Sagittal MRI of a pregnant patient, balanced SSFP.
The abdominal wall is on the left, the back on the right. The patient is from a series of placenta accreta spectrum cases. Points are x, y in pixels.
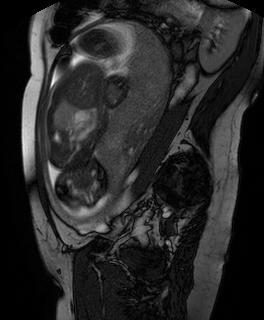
Maternal kidney: (208, 59).
Fetal limb: (113, 93).
Fetal trunk: (79, 119).
Paraspinal muscle: (201, 126).
Placenta: (135, 138).
Iliopsoas muscle: (163, 140).
Gluteal muscle: (180, 283).